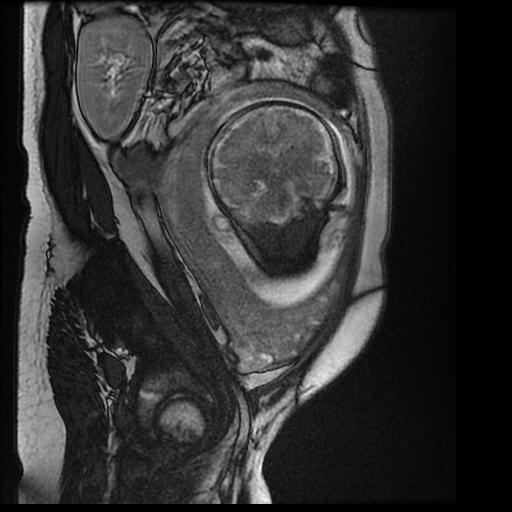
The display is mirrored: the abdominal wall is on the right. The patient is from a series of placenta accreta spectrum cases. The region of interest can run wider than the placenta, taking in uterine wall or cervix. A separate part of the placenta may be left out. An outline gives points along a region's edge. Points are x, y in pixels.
Sagittal MRI of a pregnant patient, balanced SSFP.
Position of the placental region of interest: outline 272,81 230,89 200,111 170,151 155,185 171,237 214,304 237,370 256,372 293,362 323,330 345,294 349,249 349,243 334,279 308,302 274,309 255,297 208,231 203,210 202,149 219,115 254,96 292,94 313,101 331,117 328,107 311,91.
The region spans about 55% of the picture's height.